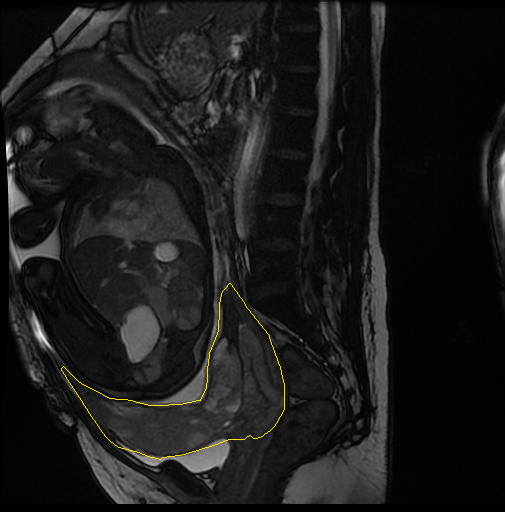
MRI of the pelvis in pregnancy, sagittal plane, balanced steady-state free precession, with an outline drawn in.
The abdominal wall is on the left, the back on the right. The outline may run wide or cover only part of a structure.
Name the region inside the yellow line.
The region of interest for placenta accreta. It takes up about 5% of the picture's area.